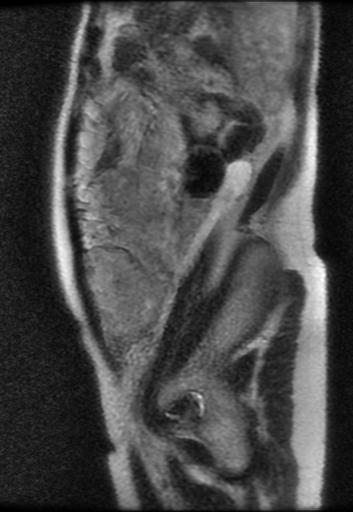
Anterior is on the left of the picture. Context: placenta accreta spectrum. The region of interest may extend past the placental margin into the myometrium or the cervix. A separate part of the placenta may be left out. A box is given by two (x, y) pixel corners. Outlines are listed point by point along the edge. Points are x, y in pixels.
Placental MRI, sagittal, single-shot TSE, slices from one side toward the other.
Image 1: region of interest for placenta accreta, outline (160, 117) (179, 134) (179, 153) (163, 184) (172, 279) (147, 330) (114, 351) (104, 339) (86, 269) (89, 250) (115, 235) (97, 186) (131, 170) (143, 136).
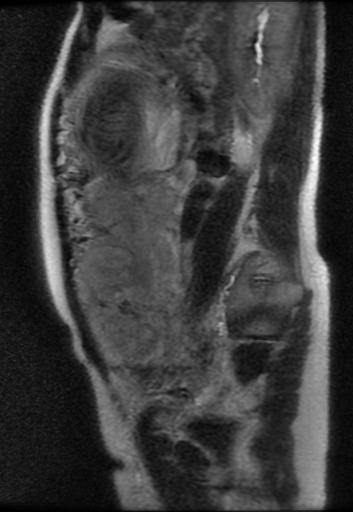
Image 2: region of interest, box (68, 169)-(219, 398).
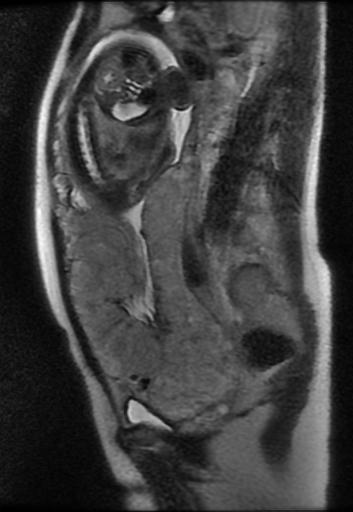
Image 3: region of interest, outline (180, 162) (192, 163) (181, 250) (185, 280) (198, 302) (228, 327) (234, 355) (235, 384) (226, 410) (199, 426) (177, 425) (108, 373) (79, 314) (59, 219) (76, 204) (129, 223) (142, 271) (141, 286) (123, 295) (125, 308) (148, 321) (155, 310) (146, 205) (164, 172).
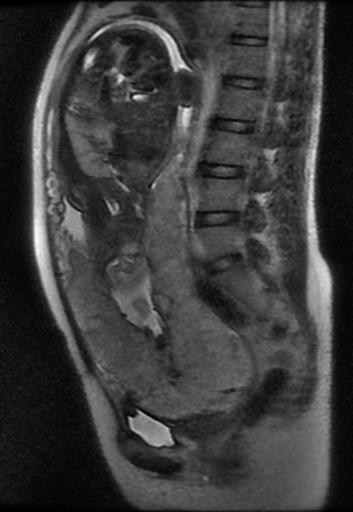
Image 4: region of interest, outline (179, 148) (195, 283) (251, 352) (252, 375) (238, 405) (171, 425) (139, 409) (104, 374) (72, 316) (52, 239) (62, 232) (78, 245) (112, 307) (131, 325) (148, 337) (166, 331) (142, 220) (147, 189).
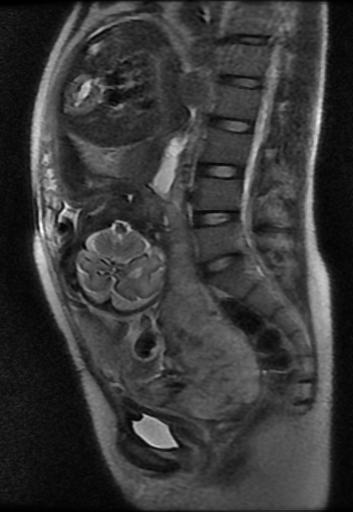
Image 5: region of interest, outline (188, 161) (185, 236) (195, 270) (261, 375) (257, 402) (230, 436) (205, 444) (102, 377) (70, 313) (94, 318) (123, 348) (129, 367) (147, 378) (177, 365) (160, 307) (169, 276) (170, 197).
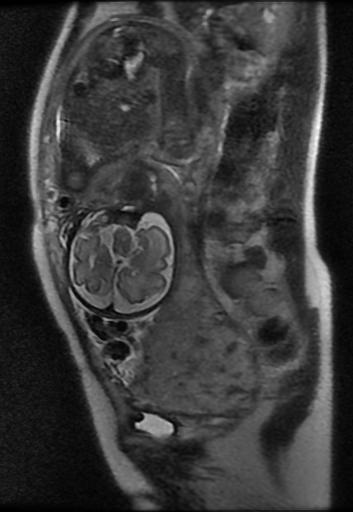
Image 6: region of interest, outline (168, 170) (197, 216) (208, 288) (248, 340) (251, 405) (235, 418) (178, 417) (134, 404) (127, 391) (143, 371) (146, 332) (178, 275) (181, 242) (162, 199).
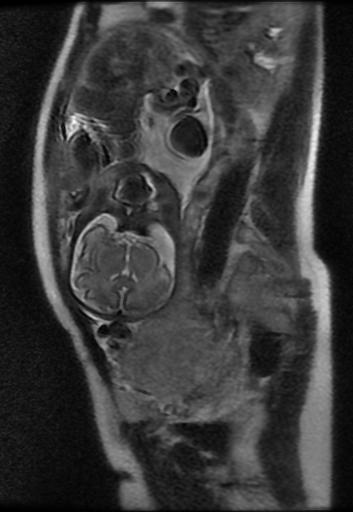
Image 7: region of interest, outline (210, 164) (216, 173) (193, 235) (192, 265) (214, 329) (237, 344) (235, 377) (213, 403) (195, 413) (173, 413) (129, 383) (120, 364) (135, 332) (162, 315) (175, 293) (183, 223).
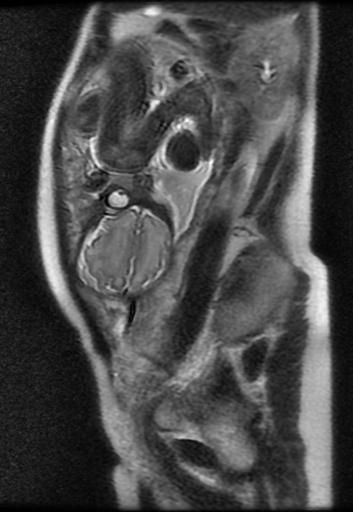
Image 8: region of interest, outline (193, 232) (173, 299) (148, 357) (120, 361) (119, 347) (129, 335) (139, 295) (166, 269) (179, 242).
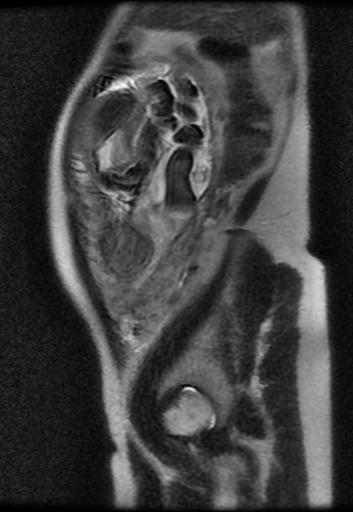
Image 9: region of interest, outline (93, 182) (109, 195) (100, 231) (103, 258) (119, 280) (135, 288) (185, 231) (201, 206) (180, 287) (159, 320) (127, 326) (104, 302) (84, 259) (77, 226) (80, 199).